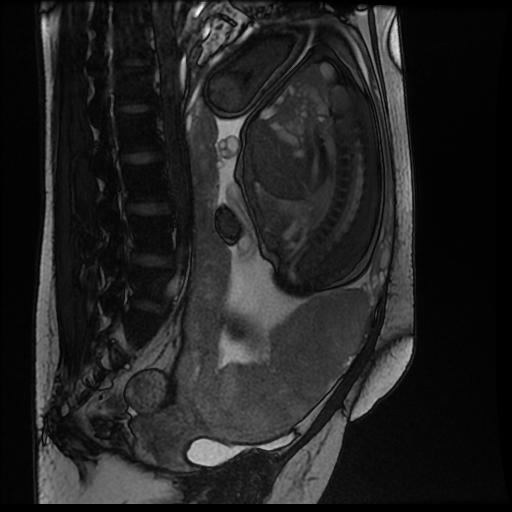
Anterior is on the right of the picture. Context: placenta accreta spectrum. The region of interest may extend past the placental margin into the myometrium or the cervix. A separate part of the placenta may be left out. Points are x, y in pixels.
Sagittal MRI of a pregnant patient, balanced SSFP.
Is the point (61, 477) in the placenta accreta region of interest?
No, it is outside.
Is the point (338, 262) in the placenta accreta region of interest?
No, it is outside.
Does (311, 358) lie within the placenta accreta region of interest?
Yes.